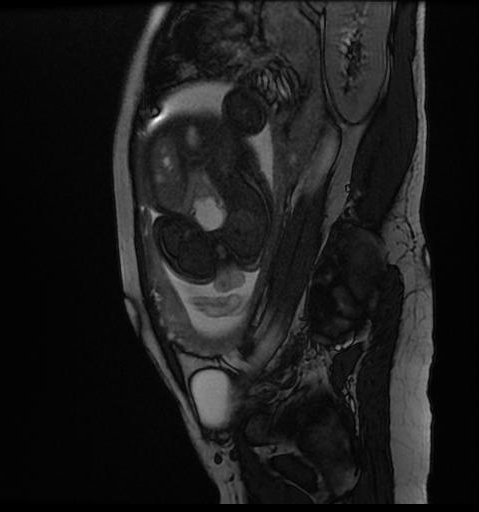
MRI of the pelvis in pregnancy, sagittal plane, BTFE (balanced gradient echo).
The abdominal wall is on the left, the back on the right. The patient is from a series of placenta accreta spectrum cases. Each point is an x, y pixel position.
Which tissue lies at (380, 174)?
Paraspinal muscle.
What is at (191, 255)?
Fetal limb.
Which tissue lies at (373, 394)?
Gluteal muscle.
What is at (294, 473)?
Femoral head.
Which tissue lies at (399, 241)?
Subcutaneous fat.